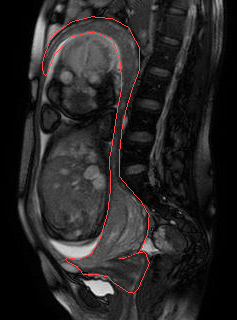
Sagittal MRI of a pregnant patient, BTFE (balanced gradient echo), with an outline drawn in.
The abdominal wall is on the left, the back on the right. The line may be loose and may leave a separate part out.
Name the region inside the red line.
The region of interest for placenta accreta. At its thickest the region measures about 15% of its long extent. From top to bottom the region covers roughly 85% of the picture.